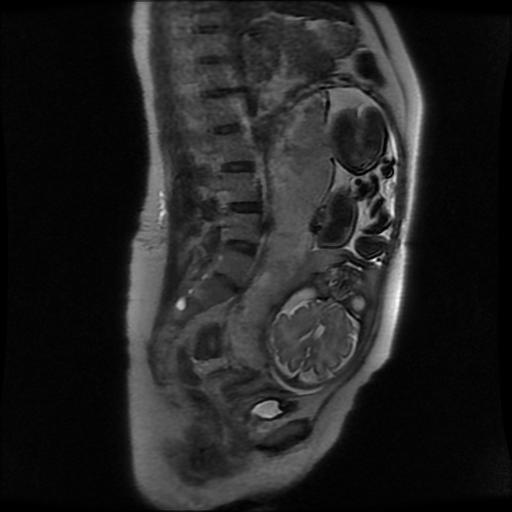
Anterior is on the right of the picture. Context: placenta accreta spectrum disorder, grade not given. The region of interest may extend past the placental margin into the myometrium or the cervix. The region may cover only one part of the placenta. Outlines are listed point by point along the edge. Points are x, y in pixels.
Sagittal MRI of a pregnant patient, single-shot turbo spin echo.
The region of interest for placenta accreta fills about 6% of the picture.
{"region of interest for placenta accreta": "outline 323,85 291,94 269,129 264,176 270,223 229,330 230,357 238,368 206,379 215,405 229,415 279,384 268,377 262,329 280,282 314,242 310,215 333,172"}